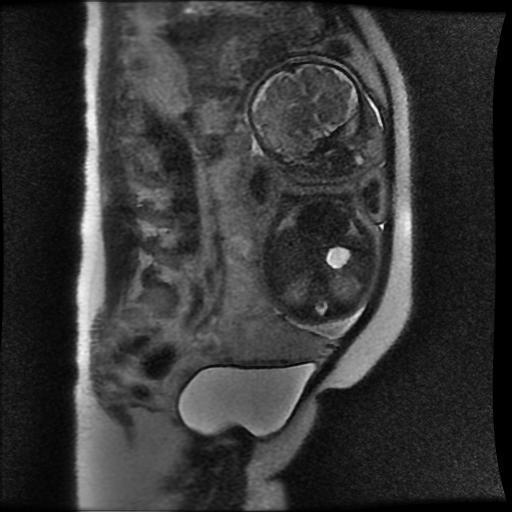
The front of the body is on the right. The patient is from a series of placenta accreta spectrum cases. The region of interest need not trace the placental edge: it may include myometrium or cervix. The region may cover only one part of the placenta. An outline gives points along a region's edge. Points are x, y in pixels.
MRI of the pelvis in pregnancy, sagittal plane, single-shot turbo spin echo (ssh-TSE).
Position of the region of interest for placenta accreta: outline (236, 115) (207, 174) (219, 267) (216, 298) (196, 330) (196, 351) (199, 357) (221, 362) (285, 365) (312, 358) (334, 341) (292, 327) (264, 294) (257, 269) (258, 215) (236, 187) (247, 147) (246, 125).
The region fills about 5% of the picture.